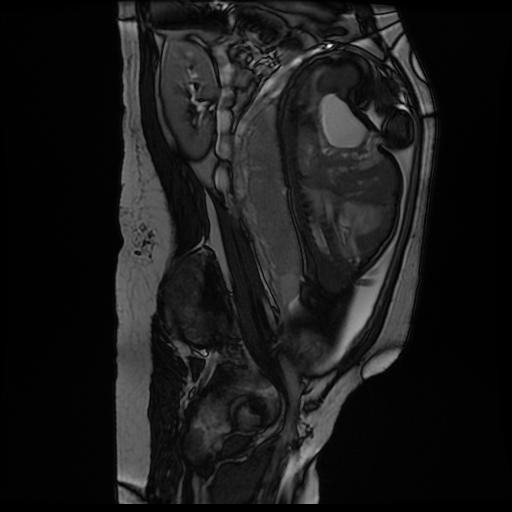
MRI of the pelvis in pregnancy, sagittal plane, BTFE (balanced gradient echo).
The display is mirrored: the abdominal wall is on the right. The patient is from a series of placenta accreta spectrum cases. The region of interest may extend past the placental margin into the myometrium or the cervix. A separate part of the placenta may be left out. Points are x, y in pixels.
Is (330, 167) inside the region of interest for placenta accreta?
No.
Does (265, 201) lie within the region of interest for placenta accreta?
Yes, it is inside.